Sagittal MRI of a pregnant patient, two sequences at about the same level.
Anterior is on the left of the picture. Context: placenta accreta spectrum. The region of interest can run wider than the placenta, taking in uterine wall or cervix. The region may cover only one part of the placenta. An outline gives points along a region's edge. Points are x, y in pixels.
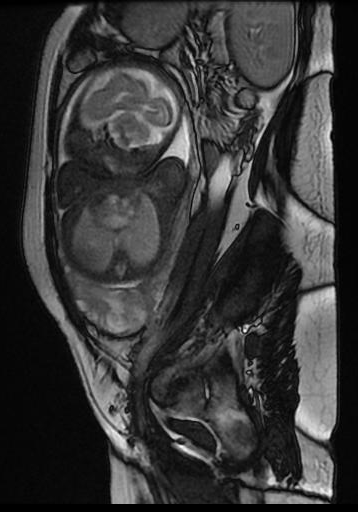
Image 1, balanced steady-state free precession: placental region of interest, outline (63, 271) (92, 285) (126, 290) (151, 279) (153, 311) (145, 325) (135, 333) (104, 329) (81, 311) (68, 290).
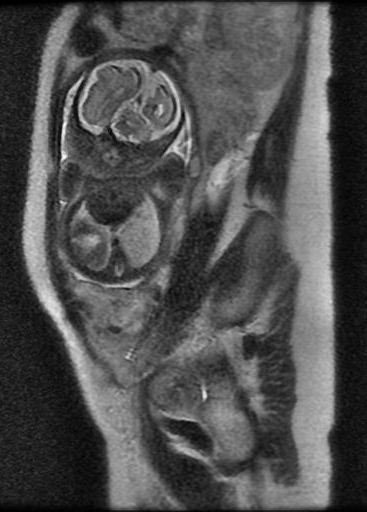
Image 2, single-shot TSE: region of interest, outline (165, 262) (156, 314) (132, 336) (99, 327) (78, 310) (63, 269) (69, 269) (96, 289) (131, 289) (146, 281).